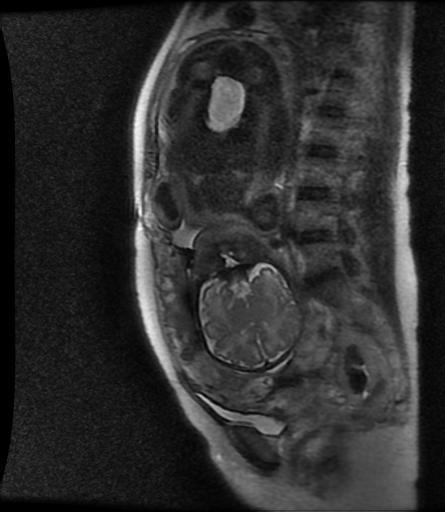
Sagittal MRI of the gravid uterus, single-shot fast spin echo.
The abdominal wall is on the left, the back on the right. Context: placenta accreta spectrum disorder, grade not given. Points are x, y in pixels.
Fetal trunk: (223, 57).
Maternal vertebral body: (312, 193).
Fetal brain: (226, 330).
Rectum or sigmoid colon: (378, 363).
Cervix: (290, 378).
Pubic bone: (251, 452).